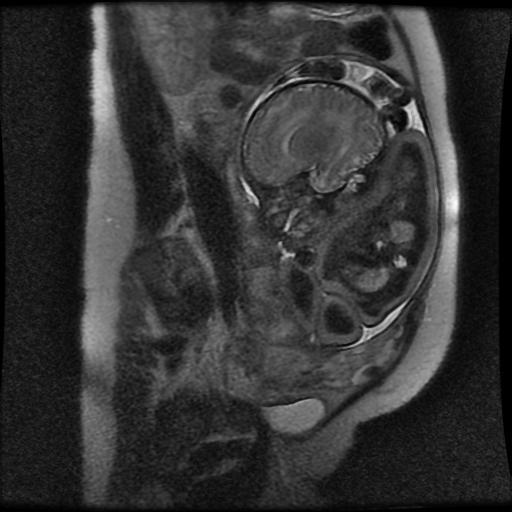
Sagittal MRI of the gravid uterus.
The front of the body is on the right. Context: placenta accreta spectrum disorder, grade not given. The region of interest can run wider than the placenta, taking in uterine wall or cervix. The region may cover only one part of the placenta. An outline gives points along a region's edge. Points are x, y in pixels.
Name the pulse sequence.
Single-shot fast spin echo.
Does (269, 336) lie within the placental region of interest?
Yes, it lies within the region.
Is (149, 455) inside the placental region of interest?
No.
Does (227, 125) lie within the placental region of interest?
No, it is outside.
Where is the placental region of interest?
Placental region of interest: outline 228,159 246,310 242,334 228,358 233,389 251,401 279,401 360,383 383,363 406,327 410,301 391,327 365,344 344,351 310,346 287,313 277,284 276,252.